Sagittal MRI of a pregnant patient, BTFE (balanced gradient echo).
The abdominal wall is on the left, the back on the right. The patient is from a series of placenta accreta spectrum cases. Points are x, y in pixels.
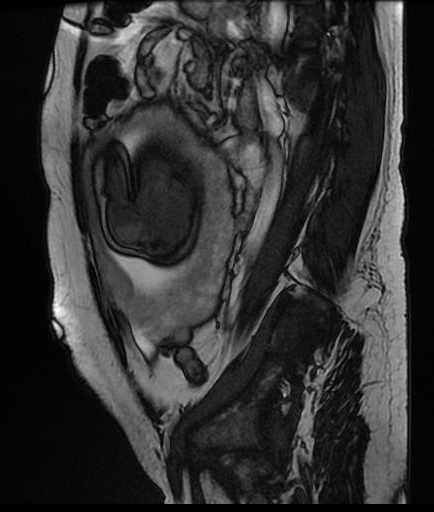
{"maternal bowel": "(103, 83)", "iliopsoas muscle": "(261, 272)", "placenta": "(139, 308)", "subcutaneous fat": "(378, 341)"}